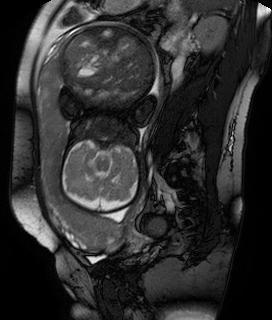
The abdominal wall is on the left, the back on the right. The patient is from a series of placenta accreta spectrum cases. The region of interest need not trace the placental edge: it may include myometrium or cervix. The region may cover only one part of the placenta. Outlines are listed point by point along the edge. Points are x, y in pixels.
Sagittal MRI of a pregnant patient, balanced SSFP.
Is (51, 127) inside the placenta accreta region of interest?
Yes.
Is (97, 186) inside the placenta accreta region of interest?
No, it is outside.
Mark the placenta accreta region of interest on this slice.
Placenta accreta region of interest: outline 60,37 57,56 60,79 55,97 65,129 59,152 59,194 72,207 95,218 122,223 130,210 125,232 117,248 103,252 78,249 64,239 47,216 39,176 36,90 39,71.